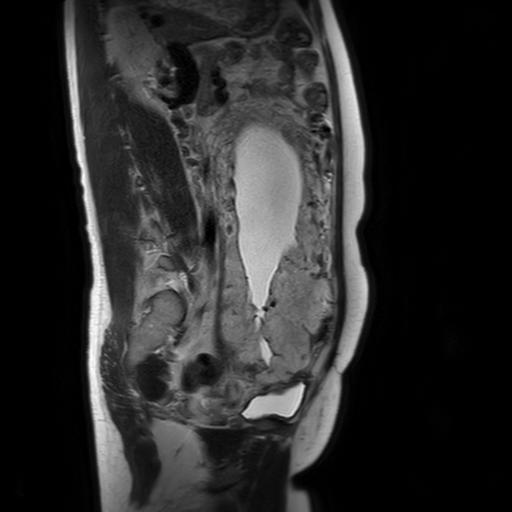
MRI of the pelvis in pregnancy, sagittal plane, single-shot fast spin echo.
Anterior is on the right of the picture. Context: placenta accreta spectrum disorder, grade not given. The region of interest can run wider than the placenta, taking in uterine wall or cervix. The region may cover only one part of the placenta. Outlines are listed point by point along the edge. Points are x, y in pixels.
Region of interest for placenta accreta: outline (309, 181) (304, 182) (297, 215) (300, 243) (281, 257) (280, 273) (275, 275) (270, 292) (264, 328) (275, 350) (270, 366) (260, 358) (259, 326) (254, 326) (229, 220) (223, 238) (218, 304) (218, 334) (229, 368) (215, 387) (219, 405) (230, 413) (241, 410) (256, 395) (281, 392) (303, 379) (332, 321) (331, 257) (321, 206).
- The region takes up about 6% of the picture's area.